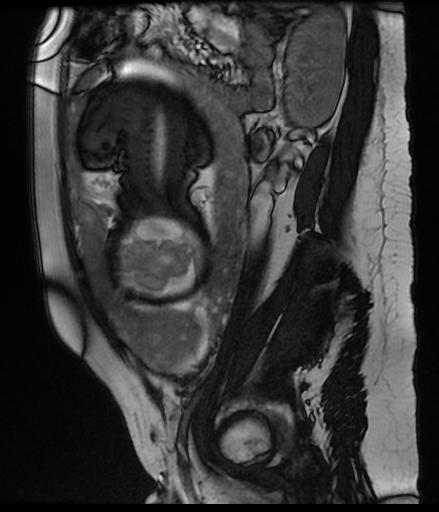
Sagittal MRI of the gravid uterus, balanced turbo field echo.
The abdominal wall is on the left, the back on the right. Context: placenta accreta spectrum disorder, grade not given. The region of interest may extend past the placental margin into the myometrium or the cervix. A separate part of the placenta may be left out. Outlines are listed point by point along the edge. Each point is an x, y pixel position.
Placenta accreta region of interest: outline 181,66 224,89 237,115 245,148 246,245 227,324 217,345 192,372 165,374 152,369 123,344 106,320 77,248 72,197 95,205 106,237 109,288 123,305 160,314 188,310 211,288 213,184 218,159 209,117 203,114.
- The region fills about 7% of the picture.